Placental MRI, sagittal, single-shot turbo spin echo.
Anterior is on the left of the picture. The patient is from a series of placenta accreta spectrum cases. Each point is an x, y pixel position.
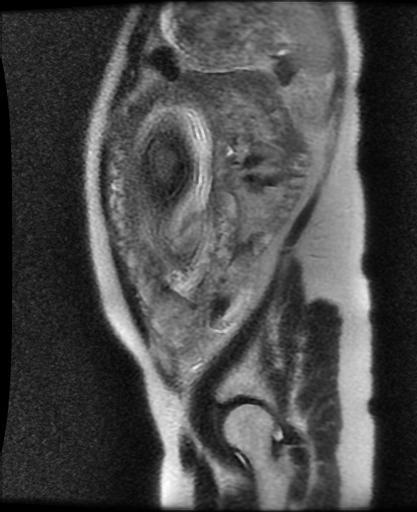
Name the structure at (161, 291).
Placenta.
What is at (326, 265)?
Subcutaneous fat.
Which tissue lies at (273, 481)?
Femoral head.
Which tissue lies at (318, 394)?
Gluteal muscle.
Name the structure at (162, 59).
Maternal bowel.